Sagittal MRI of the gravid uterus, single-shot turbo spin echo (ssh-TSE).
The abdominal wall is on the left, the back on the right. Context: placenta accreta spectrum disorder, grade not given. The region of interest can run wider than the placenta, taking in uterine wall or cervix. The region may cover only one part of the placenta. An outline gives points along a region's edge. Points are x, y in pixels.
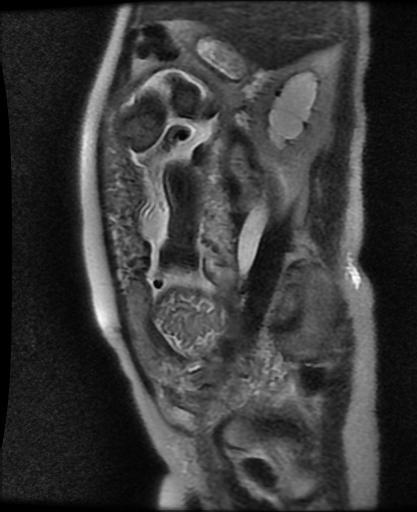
{"region of interest for placenta accreta": "outline 137,229 148,245 148,266 143,275 148,300 145,331 155,348 192,374 213,356 221,340 223,377 204,401 187,409 170,399 132,352 119,270"}
The region is at most about 20% as thick as it is long. It spans about 35% of the picture's height.